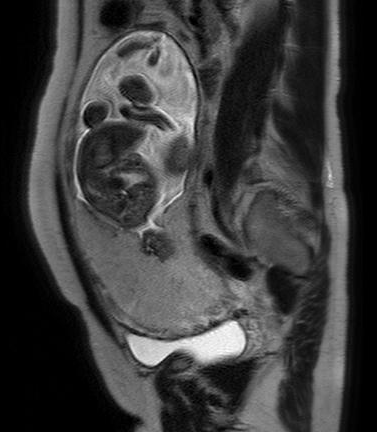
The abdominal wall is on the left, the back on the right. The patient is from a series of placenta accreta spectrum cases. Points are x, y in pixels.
MRI of the pelvis in pregnancy, sagittal plane, single-shot turbo spin echo (ssh-TSE).
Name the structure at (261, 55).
Iliopsoas muscle.
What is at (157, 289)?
Placenta.
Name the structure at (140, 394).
Subcutaneous fat.
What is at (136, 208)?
Fetal trunk.
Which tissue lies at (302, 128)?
Paraspinal muscle.